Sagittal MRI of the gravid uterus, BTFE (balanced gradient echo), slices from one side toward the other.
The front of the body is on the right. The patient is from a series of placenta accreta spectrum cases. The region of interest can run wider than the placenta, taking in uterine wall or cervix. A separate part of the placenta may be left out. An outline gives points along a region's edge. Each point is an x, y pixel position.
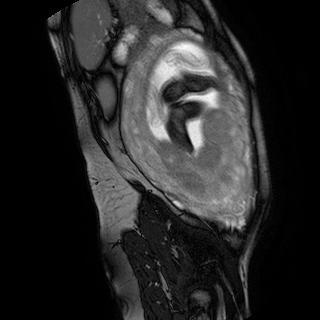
Image 1: placental region of interest, outline 217,106 205,112 207,141 195,155 183,153 169,143 155,143 155,154 167,185 167,197 177,208 220,224 237,225 250,196 252,149 240,119.
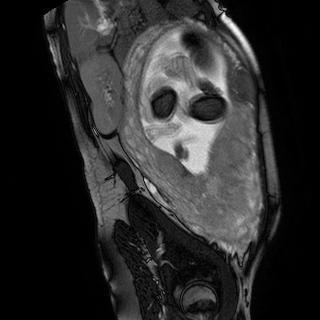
Image 2: region of interest, outline 243,100 219,132 201,176 186,173 155,151 156,175 173,210 199,236 233,247 244,245 252,234 258,207 252,114.
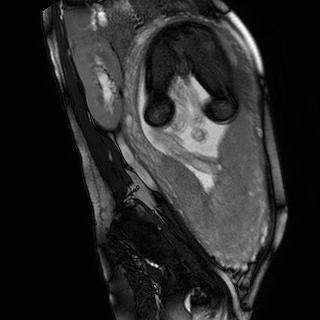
Image 3: region of interest, outline 245,105 220,142 221,173 208,196 187,171 164,154 156,159 156,178 161,187 193,233 225,266 248,264 261,253 267,239 261,135 256,114.
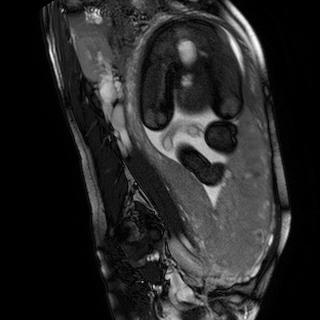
Image 4: region of interest, outline 247,106 231,171 213,210 207,193 186,169 156,150 151,149 148,156 193,237 208,288 251,280 258,273 274,231 269,155 263,133.
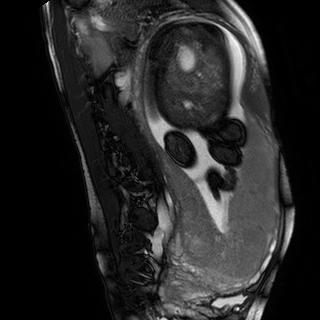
Image 5: region of interest, outline 246,109 249,136 243,171 230,227 222,235 185,174 157,147 174,205 160,282 161,297 167,304 198,305 215,296 240,293 258,280 272,255 279,224 274,170 277,154.
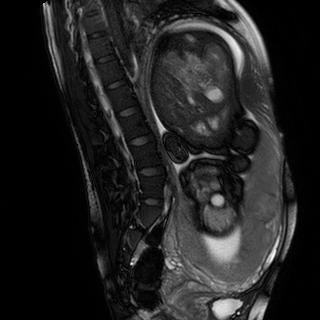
Image 6: region of interest, outline 260,128 262,140 254,156 247,193 247,223 234,262 221,265 211,260 170,170 174,204 164,233 166,306 186,310 217,298 238,298 269,266 282,229 282,158.
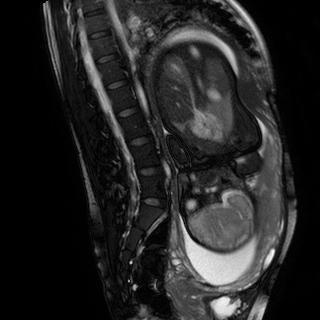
Image 7: region of interest, outline 270,139 268,140 262,166 259,193 259,241 244,274 223,287 228,290 238,291 253,282 269,265 282,237 283,205 280,165 275,142.
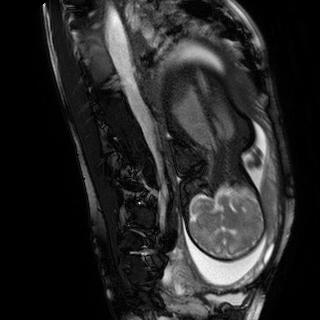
Image 8: region of interest, outline 270,140 266,161 260,178 265,210 267,242 272,237 277,222 278,209 278,167 275,152.
The region is largest on image 5.